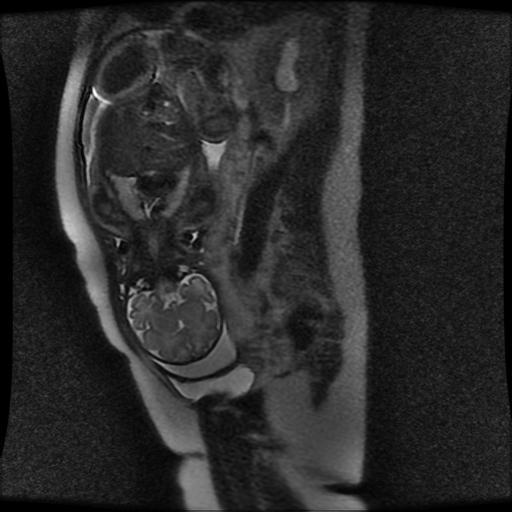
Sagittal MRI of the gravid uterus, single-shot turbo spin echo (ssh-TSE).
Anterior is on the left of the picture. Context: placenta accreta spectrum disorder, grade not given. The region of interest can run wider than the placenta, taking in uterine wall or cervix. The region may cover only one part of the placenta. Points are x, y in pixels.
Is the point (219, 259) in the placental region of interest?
Yes, it lies within the region.
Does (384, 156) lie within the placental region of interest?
No, it lies outside the region.
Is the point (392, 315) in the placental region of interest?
No.